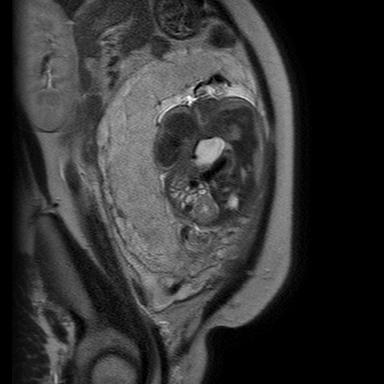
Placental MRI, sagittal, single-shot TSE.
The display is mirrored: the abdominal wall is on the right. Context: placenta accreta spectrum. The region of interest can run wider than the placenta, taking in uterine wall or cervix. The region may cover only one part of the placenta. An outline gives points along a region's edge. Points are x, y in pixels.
At its thickest the placenta accreta region of interest measures about 20% of its long extent.
Position of the placenta accreta region of interest: outline (201, 48) (152, 59) (113, 93) (97, 134) (102, 191) (121, 257) (142, 280) (149, 304) (161, 311) (199, 292) (215, 270) (213, 260) (186, 252) (166, 214) (150, 150) (162, 103) (216, 72) (228, 81) (247, 83) (242, 63).